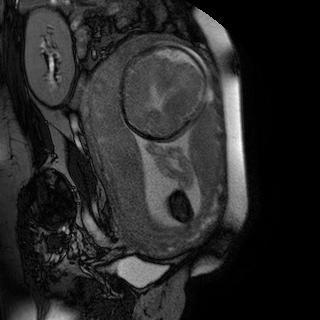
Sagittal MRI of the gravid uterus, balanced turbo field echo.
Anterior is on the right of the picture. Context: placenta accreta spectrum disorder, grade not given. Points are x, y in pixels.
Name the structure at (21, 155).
Subcutaneous fat.
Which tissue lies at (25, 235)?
Gluteal muscle.
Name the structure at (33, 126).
Paraspinal muscle.
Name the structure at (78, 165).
Iliopsoas muscle.
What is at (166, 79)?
Fetal brain.